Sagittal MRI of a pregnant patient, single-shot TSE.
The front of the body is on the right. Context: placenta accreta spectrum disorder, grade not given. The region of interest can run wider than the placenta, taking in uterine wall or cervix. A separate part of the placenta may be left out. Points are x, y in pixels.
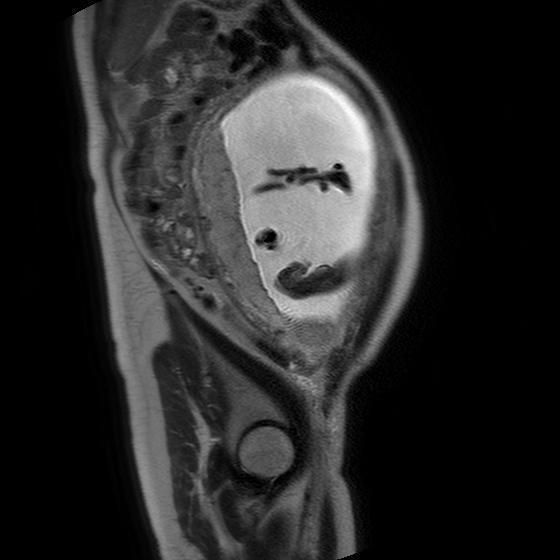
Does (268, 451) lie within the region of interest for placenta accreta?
No, it lies outside the region.
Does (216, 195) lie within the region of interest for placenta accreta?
Yes, it lies within the region.